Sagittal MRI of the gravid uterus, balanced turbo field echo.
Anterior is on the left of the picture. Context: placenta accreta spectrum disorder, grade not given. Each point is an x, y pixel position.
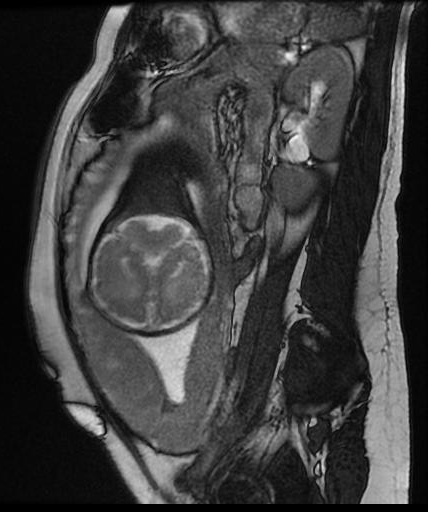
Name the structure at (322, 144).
Maternal kidney.
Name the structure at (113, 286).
Fetal brain.
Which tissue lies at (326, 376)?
Hip bone.
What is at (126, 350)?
Placenta.
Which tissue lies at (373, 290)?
Subcutaneous fat.